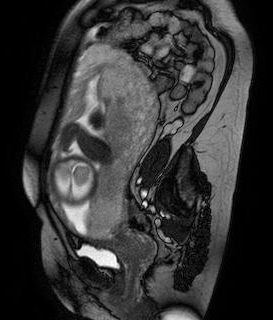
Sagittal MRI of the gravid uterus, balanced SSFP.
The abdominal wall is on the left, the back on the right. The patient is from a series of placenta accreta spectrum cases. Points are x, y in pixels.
{"maternal bowel": "(210, 63) and (196, 96)", "subcutaneous fat": "(231, 94) and (219, 152)", "cervix": "(126, 240)"}